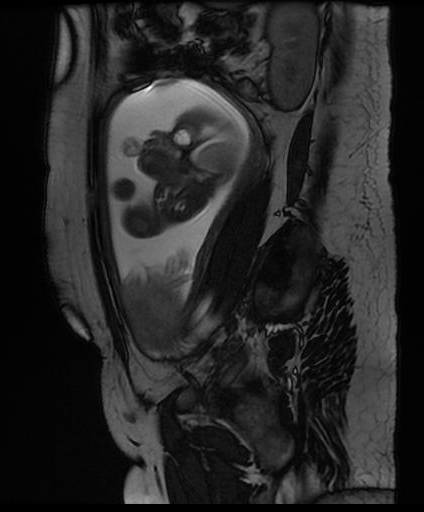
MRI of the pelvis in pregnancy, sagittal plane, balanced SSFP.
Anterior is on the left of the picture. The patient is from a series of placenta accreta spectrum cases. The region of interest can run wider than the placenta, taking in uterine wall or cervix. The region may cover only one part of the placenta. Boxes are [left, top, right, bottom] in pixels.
{"placental region of interest": "box [116, 281, 190, 357]"}
At its thickest the region measures about 60% of its long extent.